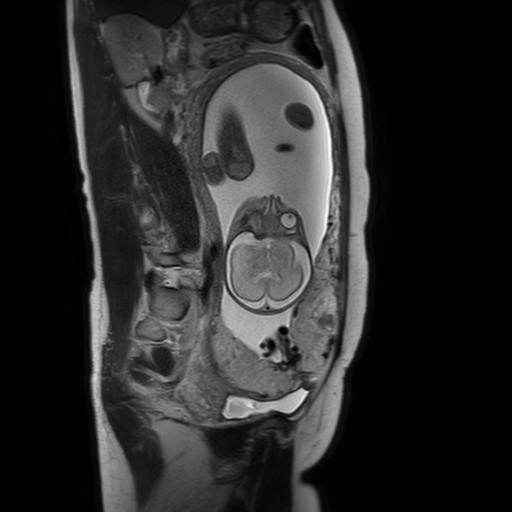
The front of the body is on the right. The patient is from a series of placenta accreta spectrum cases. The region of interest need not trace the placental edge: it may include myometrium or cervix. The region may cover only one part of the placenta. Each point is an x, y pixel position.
Placental MRI, sagittal, single-shot turbo spin echo.
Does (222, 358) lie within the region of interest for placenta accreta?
Yes, it lies within the region.
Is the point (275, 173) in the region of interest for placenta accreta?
No.
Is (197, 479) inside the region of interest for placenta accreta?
No.